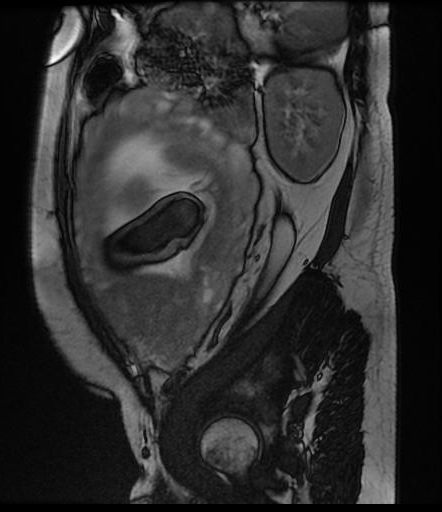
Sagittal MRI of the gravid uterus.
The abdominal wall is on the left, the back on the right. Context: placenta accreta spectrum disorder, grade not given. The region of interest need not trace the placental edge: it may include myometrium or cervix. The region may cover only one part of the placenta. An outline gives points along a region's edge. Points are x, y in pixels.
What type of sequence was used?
Balanced steady-state free precession.
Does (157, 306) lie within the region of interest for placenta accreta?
Yes, it is inside.
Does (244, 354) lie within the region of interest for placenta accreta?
No.
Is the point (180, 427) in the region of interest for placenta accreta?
No, it lies outside the region.
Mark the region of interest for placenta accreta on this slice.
Region of interest for placenta accreta: outline 229,156 248,162 258,177 239,277 178,366 156,363 125,338 102,289 122,278 152,275 187,282 218,224.